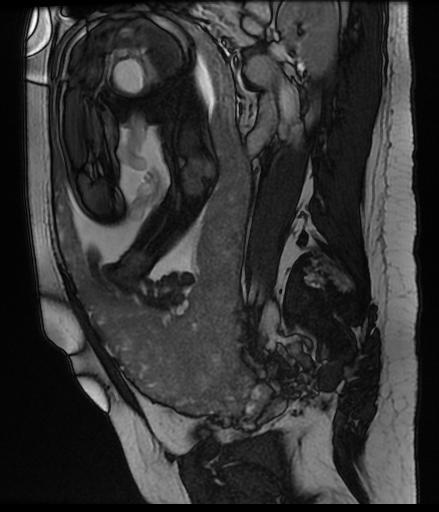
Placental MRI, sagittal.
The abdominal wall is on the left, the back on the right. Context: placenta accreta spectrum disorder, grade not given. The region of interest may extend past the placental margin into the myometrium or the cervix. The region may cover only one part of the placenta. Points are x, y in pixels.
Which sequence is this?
BTFE (balanced gradient echo).
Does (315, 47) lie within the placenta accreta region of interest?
No, it is outside.
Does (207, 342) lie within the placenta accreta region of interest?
Yes.
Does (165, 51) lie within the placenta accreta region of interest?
No.